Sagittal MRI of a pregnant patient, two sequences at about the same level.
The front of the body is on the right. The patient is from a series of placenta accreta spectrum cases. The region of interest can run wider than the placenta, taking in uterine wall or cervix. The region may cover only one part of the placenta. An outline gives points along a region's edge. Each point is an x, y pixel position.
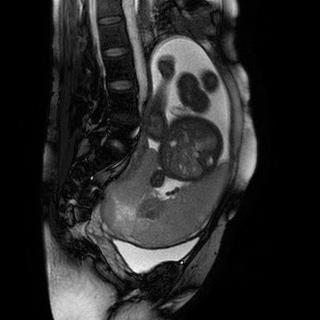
Image 1, balanced steady-state free precession: placental region of interest, outline 139,139 132,159 104,190 87,234 107,234 151,249 198,236 226,187 229,166 213,170 203,181 185,186 171,199 160,200 149,183 157,154.
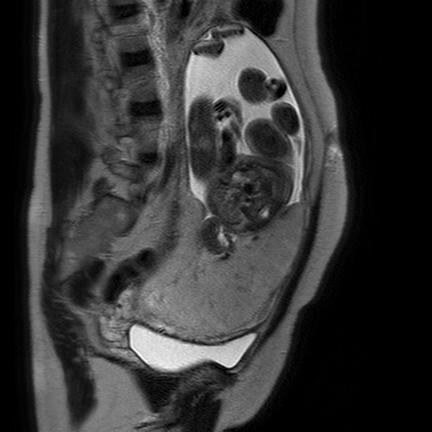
Image 2, single-shot turbo spin echo: region of interest, outline 185,195 174,195 170,248 137,292 140,316 183,338 215,344 253,329 273,309 300,250 306,216 301,203 288,208 266,230 243,238 228,258 219,259 198,236 203,209.